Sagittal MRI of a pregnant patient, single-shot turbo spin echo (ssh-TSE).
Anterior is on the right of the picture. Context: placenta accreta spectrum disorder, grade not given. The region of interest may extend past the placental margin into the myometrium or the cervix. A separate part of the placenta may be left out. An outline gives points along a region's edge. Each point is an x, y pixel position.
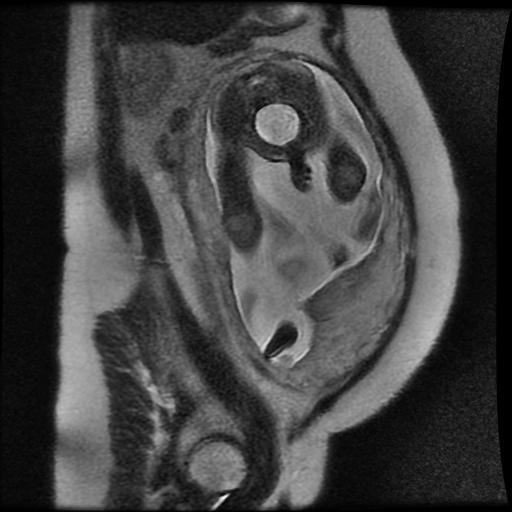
- The placental region of interest spans about 50% of the picture's height.
Position of the placental region of interest: outline 194,124 183,149 187,198 203,269 227,320 263,365 297,392 331,386 375,346 399,302 406,258 399,190 386,232 361,263 304,298 315,335 300,357 290,365 275,362 236,312 220,207.